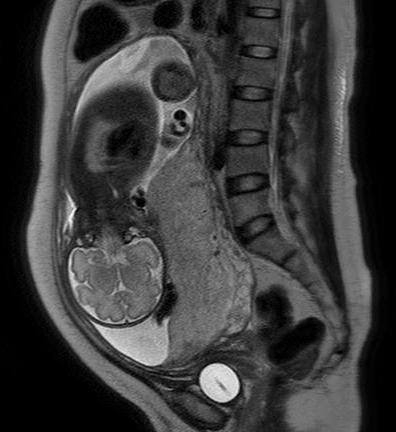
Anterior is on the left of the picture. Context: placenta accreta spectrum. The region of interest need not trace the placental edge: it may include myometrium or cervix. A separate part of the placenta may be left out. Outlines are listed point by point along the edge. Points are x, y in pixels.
Sagittal MRI of a pregnant patient.
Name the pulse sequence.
Single-shot TSE.
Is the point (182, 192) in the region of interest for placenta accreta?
Yes, it is inside.
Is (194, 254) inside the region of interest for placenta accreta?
Yes, it is inside.
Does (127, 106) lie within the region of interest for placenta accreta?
No, it lies outside the region.
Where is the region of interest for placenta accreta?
Region of interest for placenta accreta: outline 203,135 227,230 243,248 255,283 243,326 213,349 249,337 272,365 254,377 220,361 191,375 160,374 171,352 169,322 181,298 151,213 149,190 156,174 186,143.